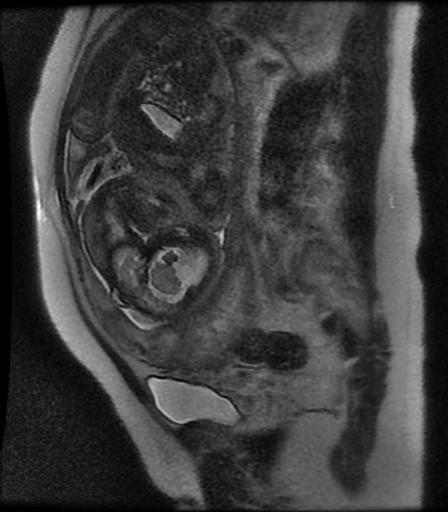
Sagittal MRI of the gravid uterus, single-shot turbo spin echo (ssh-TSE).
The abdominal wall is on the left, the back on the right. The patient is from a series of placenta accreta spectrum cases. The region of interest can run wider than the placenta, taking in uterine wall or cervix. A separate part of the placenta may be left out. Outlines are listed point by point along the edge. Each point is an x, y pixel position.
Measurements: The placental region of interest fills about 4% of the picture. From top to bottom the region covers roughly 30% of the picture.
Placental region of interest: outline (240, 215) (244, 222) (249, 331) (227, 359) (207, 369) (178, 370) (127, 353) (100, 323) (82, 285) (74, 246) (77, 234) (84, 257) (116, 297) (125, 317) (143, 329) (164, 328) (192, 316) (214, 291) (225, 258) (227, 229) (233, 217).